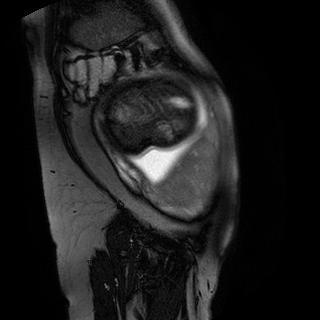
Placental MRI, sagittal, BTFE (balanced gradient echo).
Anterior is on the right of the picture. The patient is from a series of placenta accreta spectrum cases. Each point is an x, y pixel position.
Iliopsoas muscle: (79, 122).
Fetal trunk: (147, 130).
Placenta: (204, 174).
Gluteal muscle: (82, 204).